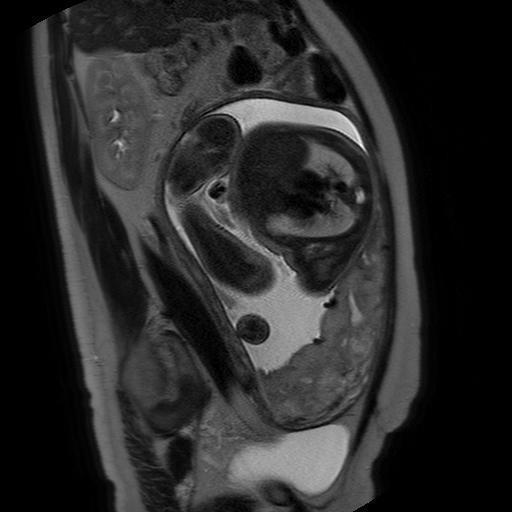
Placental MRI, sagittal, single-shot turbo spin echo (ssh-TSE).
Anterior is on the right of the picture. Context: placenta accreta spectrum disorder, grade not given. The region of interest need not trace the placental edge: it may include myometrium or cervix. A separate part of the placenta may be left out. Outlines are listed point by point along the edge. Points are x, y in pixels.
The region of interest for placenta accreta takes up about 5% of the picture's area. At its thickest the region measures about 30% of its long extent.
Region of interest for placenta accreta: outline 379,213 327,311 320,339 280,370 253,370 268,414 293,432 336,418 366,391 379,363 389,281 389,237.